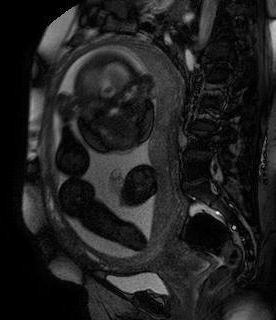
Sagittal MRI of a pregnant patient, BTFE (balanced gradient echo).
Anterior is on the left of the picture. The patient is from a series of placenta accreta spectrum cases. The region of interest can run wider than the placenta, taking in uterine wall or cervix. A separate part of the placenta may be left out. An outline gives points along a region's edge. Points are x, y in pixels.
{"placenta accreta region of interest": "outline (122, 35) (143, 38) (156, 44) (170, 57) (185, 79) (182, 110) (177, 123) (177, 155) (179, 188) (186, 201) (187, 211) (179, 236) (185, 245) (212, 256) (204, 273) (189, 281) (165, 277) (153, 267) (149, 257) (158, 196) (158, 177) (150, 156) (150, 141) (157, 113) (157, 79) (150, 64) (132, 48) (118, 41)"}
At its thickest the region measures about 15% of its long extent.